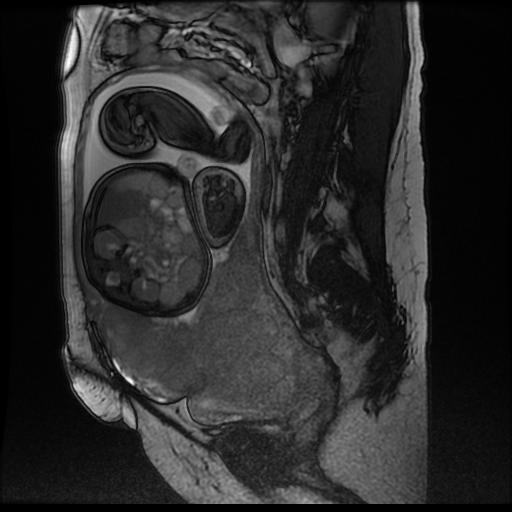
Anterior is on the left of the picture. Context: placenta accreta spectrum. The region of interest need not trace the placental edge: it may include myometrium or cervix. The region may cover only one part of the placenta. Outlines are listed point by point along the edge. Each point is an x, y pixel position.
MRI of the pelvis in pregnancy, sagittal plane, BTFE (balanced gradient echo).
- The placenta accreta region of interest fills about 10% of the picture.
Position of the placenta accreta region of interest: outline 259,204 267,279 296,328 314,348 329,352 339,371 334,399 309,423 290,429 266,420 197,422 185,396 166,402 148,397 105,353 91,315 90,291 152,323 197,320 218,264.